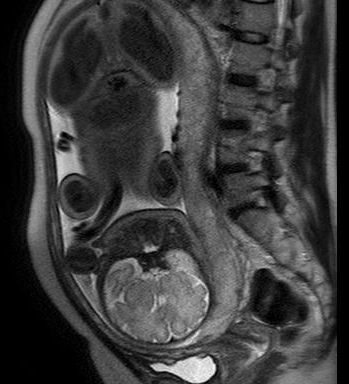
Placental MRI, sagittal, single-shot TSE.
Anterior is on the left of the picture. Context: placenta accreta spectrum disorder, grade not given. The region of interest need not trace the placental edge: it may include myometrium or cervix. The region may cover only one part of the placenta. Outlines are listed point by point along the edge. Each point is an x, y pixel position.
Measurements: The region of interest for placenta accreta takes up about 10% of the picture's area. It is at most about 15% as thick as it is long.
Region of interest for placenta accreta: outline 153,0 169,3 188,19 209,49 216,70 207,164 209,192 252,265 247,296 250,316 276,328 274,345 251,367 231,369 220,351 194,346 205,329 213,302 212,268 204,236 187,207 184,170 175,151 174,132 182,69 180,44 159,7 150,2.